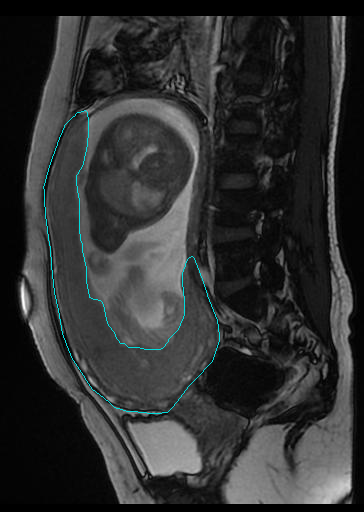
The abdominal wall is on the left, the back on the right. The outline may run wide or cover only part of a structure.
Sagittal MRI of a pregnant patient, balanced SSFP, with an outline drawn in.
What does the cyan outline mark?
The placenta accreta region of interest. From top to bottom the region covers roughly 60% of the picture. It takes up about 9% of the picture's area.